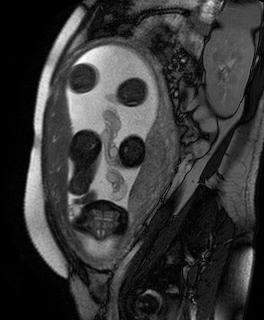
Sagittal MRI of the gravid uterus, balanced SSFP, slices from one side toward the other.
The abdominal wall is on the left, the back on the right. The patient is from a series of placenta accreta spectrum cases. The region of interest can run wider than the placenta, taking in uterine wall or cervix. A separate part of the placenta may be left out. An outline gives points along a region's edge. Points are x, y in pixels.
Image 1: placenta accreta region of interest, outline 163,108 173,111 177,130 174,174 153,211 128,246 131,225 129,195 145,157 148,136.
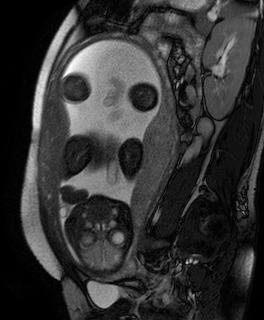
Image 2: region of interest, outline 169,95 174,97 179,146 177,162 138,244 137,259 143,265 143,277 120,277 132,253 136,234 131,200 143,166 144,136 148,125.
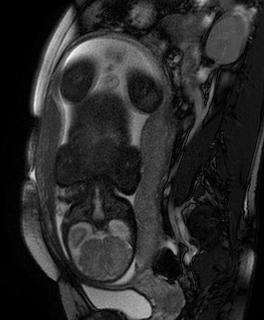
Image 3: region of interest, outline 172,106 172,144 158,204 161,227 148,267 169,285 180,288 183,299 176,306 166,306 135,289 131,280 136,272 138,226 134,198 143,169 142,132 149,118.
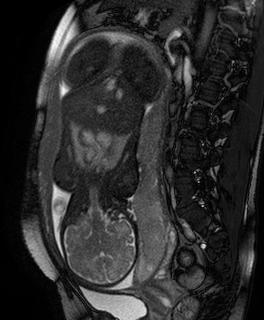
Image 4: region of interest, outline 169,88 161,168 176,247 167,271 186,292 186,299 164,312 145,302 132,284 140,250 135,196 143,175 139,160 142,127 147,113.
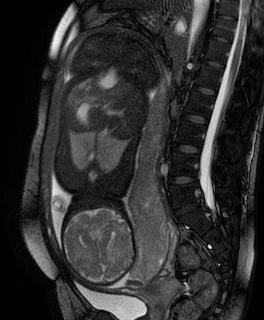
Image 5: region of interest, outline 165,83 169,133 160,173 176,230 174,274 183,287 162,313 145,299 120,290 138,264 139,243 129,193 150,104.
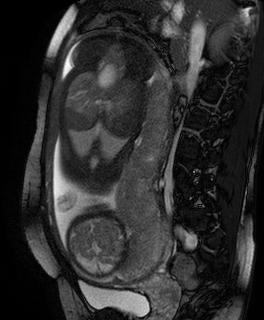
Image 6: region of interest, outline 159,75 170,87 171,141 158,192 173,244 166,271 180,290 176,310 172,311 161,311 142,293 117,285 124,281 119,272 127,258 133,229 117,206 116,194 144,127 152,84.
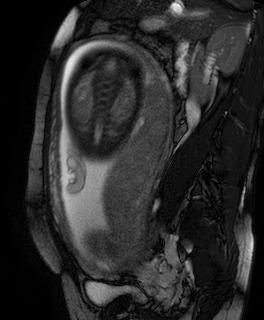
Image 7: region of interest, outline 164,74 170,83 171,142 166,168 149,200 151,253 138,271 116,272 118,249 103,207 103,190 132,137 146,90 154,78.
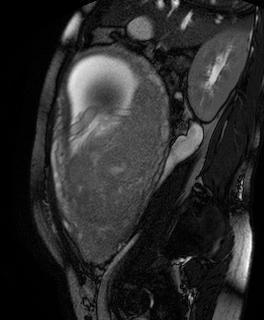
Image 8: region of interest, outline 128,54 138,54 162,83 169,112 167,155 131,240 109,263 92,266 63,227 53,169 76,155 96,133 123,122 130,112 139,83.
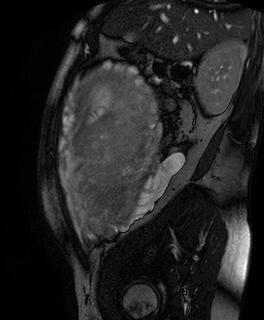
Image 9: region of interest, outline 105,60 119,60 138,68 151,88 164,128 154,166 122,231 114,239 88,249 75,231 66,200 59,167 59,132 61,111 83,72 90,73 84,119 93,120 110,105 113,92 95,81.